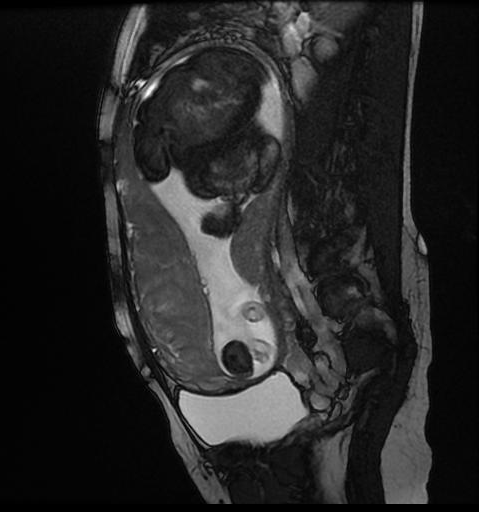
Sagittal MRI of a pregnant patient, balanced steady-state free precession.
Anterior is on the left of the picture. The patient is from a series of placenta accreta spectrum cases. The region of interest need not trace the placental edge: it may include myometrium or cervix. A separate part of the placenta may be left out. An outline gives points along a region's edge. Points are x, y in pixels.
Placental region of interest: outline 124,115 131,155 176,223 191,270 210,308 210,338 218,368 236,379 260,380 247,388 213,394 175,383 155,361 140,334 128,292 114,174.
At its thickest the region measures about 25% of its long extent. It fills about 6% of the picture.